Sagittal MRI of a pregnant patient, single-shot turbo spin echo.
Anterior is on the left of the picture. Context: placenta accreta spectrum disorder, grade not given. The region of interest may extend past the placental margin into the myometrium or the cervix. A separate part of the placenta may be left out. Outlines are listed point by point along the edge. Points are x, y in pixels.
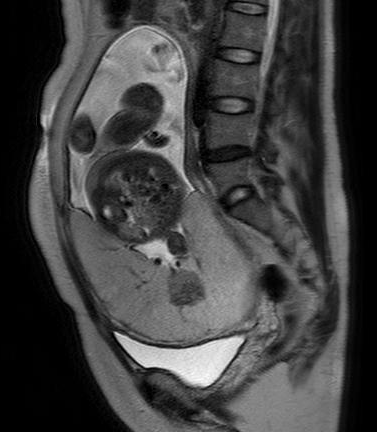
Position of the placental region of interest: outline (197, 191) (213, 201) (257, 266) (276, 321) (261, 334) (246, 329) (186, 346) (147, 343) (124, 333) (96, 302) (65, 217) (76, 209) (153, 264) (182, 270) (188, 256) (183, 215).
The region takes up about 11% of the picture's area.